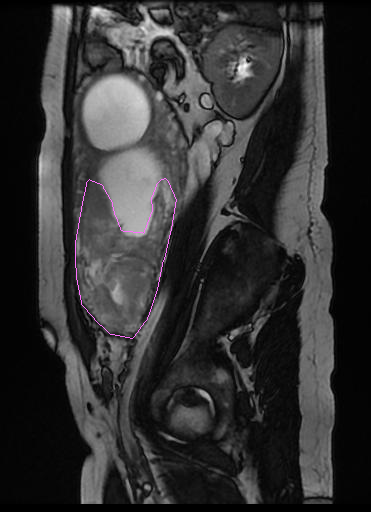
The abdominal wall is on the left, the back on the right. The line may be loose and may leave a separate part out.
MRI of the pelvis in pregnancy, sagittal plane, balanced SSFP, with an outline drawn in.
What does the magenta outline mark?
The placental region of interest. From top to bottom the region covers roughly 30% of the picture. It takes up about 5% of the picture's area.